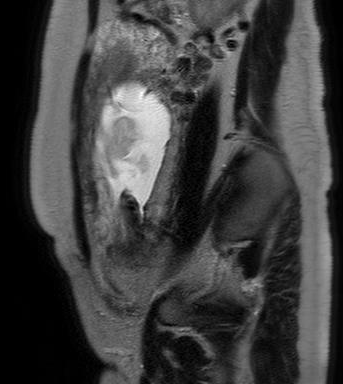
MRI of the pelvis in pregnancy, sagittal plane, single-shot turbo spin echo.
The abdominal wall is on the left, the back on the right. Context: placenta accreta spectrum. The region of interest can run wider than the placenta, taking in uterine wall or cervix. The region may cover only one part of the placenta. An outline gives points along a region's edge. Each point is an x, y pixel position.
Placental region of interest: outline (188, 115) (179, 149) (175, 236) (170, 254) (166, 261) (154, 269) (131, 271) (115, 262) (95, 245) (85, 217) (77, 162) (77, 143) (92, 122) (91, 144) (98, 169) (107, 181) (113, 204) (124, 190) (134, 194) (139, 218) (144, 222) (159, 169) (173, 140) (177, 124).
The region fills about 6% of the picture.